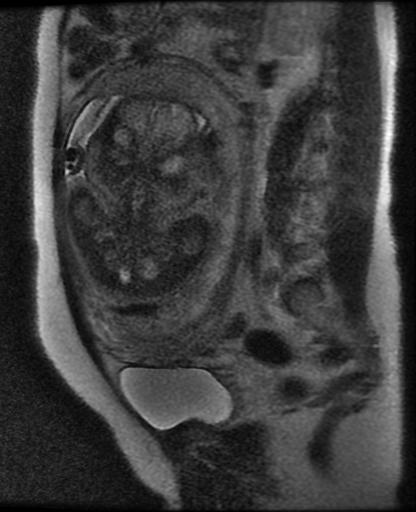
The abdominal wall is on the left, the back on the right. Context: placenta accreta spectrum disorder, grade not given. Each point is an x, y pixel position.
Sagittal MRI of a pregnant patient, single-shot fast spin echo.
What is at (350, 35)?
Paraspinal muscle.
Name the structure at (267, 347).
Rectum or sigmoid colon.
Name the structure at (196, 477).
Pubic bone.
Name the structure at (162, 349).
Myometrium.
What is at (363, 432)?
Subcutaneous fat.